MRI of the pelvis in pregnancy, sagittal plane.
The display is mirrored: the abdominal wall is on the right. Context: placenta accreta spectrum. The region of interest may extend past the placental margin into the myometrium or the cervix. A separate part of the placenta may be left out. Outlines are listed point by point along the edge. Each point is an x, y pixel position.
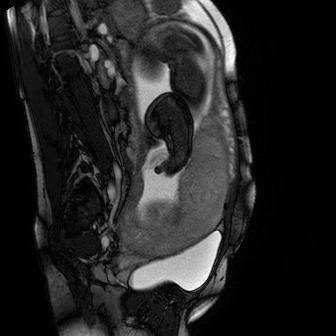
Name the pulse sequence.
Balanced turbo field echo.
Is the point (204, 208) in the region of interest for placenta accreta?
Yes, it is inside.
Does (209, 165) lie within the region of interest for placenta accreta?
Yes, it is inside.
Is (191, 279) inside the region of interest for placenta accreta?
No, it lies outside the region.
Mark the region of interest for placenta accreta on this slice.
Region of interest for placenta accreta: outline 211,110 195,137 186,173 181,177 182,213 175,227 157,231 140,226 134,202 143,182 140,172 132,172 116,227 122,242 135,253 150,258 167,256 201,239 219,221 233,183 235,154 227,120.